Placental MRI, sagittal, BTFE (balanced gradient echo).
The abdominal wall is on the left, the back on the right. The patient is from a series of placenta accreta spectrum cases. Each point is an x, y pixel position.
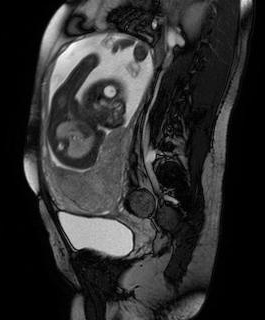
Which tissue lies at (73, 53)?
Amniotic fluid.
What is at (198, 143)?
Paraspinal muscle.
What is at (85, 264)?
Pubic bone.
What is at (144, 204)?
Rectum or sigmoid colon.
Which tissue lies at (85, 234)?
Maternal bladder.